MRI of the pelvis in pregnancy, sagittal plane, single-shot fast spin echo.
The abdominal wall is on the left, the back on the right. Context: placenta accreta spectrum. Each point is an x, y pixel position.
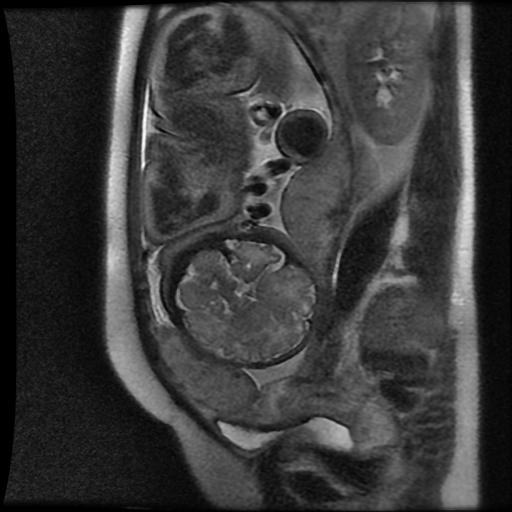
Position of the maternal kidney: (357, 69).
Position of the fetal trunk: (235, 163).
Position of the placenta: (216, 398).
Position of the subcutaneous fat: (226, 474) and (456, 484).